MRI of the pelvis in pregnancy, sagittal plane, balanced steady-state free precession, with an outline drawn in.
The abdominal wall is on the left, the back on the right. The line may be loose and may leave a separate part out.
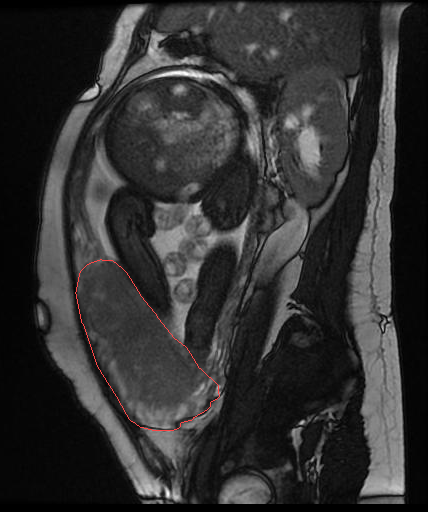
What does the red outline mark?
The placenta accreta region of interest. It spans about 35% of the picture's height. It is at most about 45% as thick as it is long.